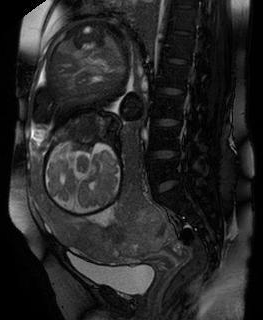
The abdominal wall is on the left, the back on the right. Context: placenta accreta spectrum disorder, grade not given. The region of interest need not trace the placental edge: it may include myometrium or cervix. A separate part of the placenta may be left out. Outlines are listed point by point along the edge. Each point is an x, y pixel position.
Sagittal MRI of the gravid uterus, BTFE (balanced gradient echo).
- The placenta accreta region of interest fills about 11% of the picture.
Position of the placenta accreta region of interest: outline 135,124 140,125 149,193 154,203 164,208 187,249 182,261 167,268 155,269 143,261 105,265 78,257 51,234 30,194 27,154 32,140 39,159 41,189 55,207 92,224 111,224 123,186 123,130.